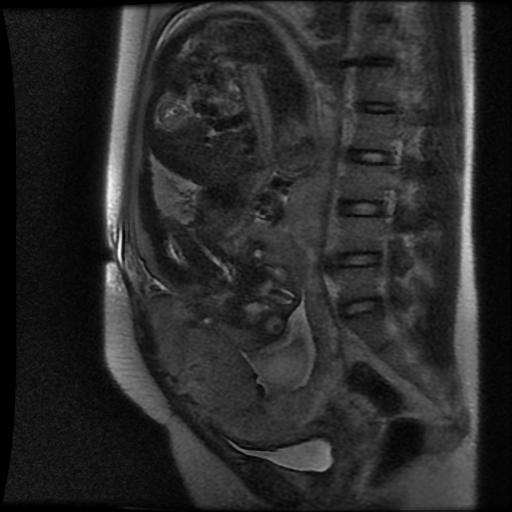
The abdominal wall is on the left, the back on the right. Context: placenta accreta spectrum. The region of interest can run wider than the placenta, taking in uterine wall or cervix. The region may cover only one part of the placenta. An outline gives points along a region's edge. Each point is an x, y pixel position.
Sagittal MRI of a pregnant patient.
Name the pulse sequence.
Single-shot turbo spin echo (ssh-TSE).
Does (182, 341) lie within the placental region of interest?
Yes.
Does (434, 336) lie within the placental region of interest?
No, it is outside.
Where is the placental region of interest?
Placental region of interest: outline 327,115 341,131 323,241 324,287 339,326 344,390 371,409 378,426 365,444 315,436 253,449 206,429 167,386 147,332 147,312 174,296 186,303 243,358 264,399 279,399 305,383 314,364 313,335 287,199 322,160.